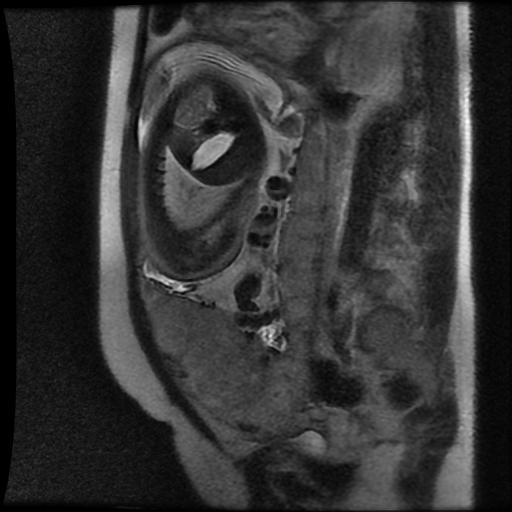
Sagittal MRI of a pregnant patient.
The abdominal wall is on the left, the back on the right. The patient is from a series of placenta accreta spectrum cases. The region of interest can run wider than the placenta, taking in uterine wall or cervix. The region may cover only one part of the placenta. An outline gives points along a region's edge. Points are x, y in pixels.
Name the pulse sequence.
Single-shot turbo spin echo.
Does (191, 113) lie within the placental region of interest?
No, it is outside.
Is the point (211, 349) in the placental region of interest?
Yes, it lies within the region.
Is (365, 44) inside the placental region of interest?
No, it is outside.
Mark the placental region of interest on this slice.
Placental region of interest: outline 319,112 322,217 304,399 291,424 272,440 236,430 194,394 143,309 144,280 219,307 264,347 283,353 280,243 299,154.